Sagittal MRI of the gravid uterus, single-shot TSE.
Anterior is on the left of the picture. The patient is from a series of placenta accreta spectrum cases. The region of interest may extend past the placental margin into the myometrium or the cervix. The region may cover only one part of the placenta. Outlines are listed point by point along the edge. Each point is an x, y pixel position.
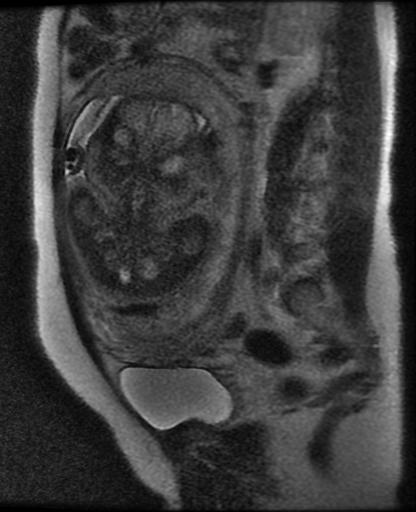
Position of the region of interest for placenta accreta: outline 155,56 203,64 250,116 246,223 221,328 205,353 176,364 133,365 103,341 118,322 159,310 193,288 218,220 220,145 208,115 173,93 132,90 81,101 82,88 98,70.
The region spans about 60% of the picture's height.